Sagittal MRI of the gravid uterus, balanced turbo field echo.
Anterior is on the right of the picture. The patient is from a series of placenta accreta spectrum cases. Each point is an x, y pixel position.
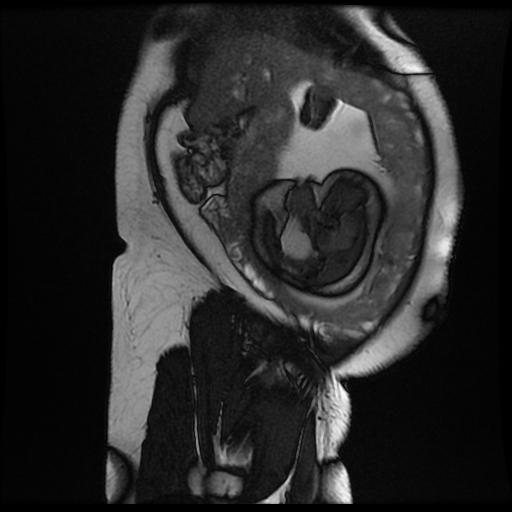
Placenta: (409, 216).
Subcutaneous fat: (165, 257).
Gluteal muscle: (220, 325).
Hip or thigh muscle: (286, 435) and (261, 475).